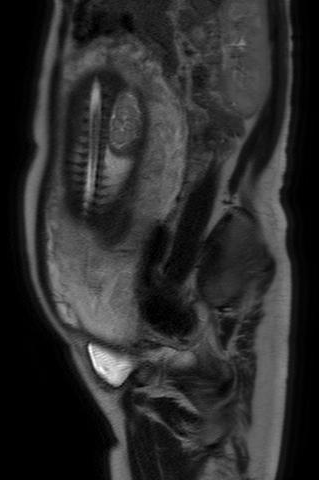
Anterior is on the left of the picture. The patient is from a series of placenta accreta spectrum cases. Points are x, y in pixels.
MRI of the pelvis in pregnancy, sagittal plane, single-shot TSE.
Position of the maternal bowel: (126, 24) and (220, 122).
Position of the maternal kidney: (246, 84).
Position of the fetal limb: (125, 115).
Position of the placenta: (67, 279).
Position of the hip or thigh muscle: (149, 443).